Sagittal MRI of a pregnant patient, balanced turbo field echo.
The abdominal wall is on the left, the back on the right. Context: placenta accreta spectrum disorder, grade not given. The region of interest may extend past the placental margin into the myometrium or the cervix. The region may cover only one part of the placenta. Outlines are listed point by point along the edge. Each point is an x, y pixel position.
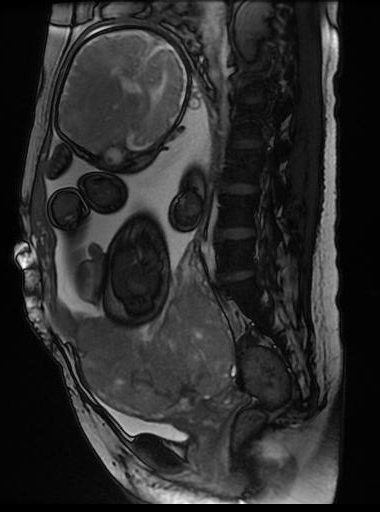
Placental region of interest: outline 196,241 231,333 235,370 229,378 249,397 221,427 139,418 98,398 59,313 62,305 72,319 110,319 153,340 174,306.
- At its thickest the region measures about 45% of its long extent.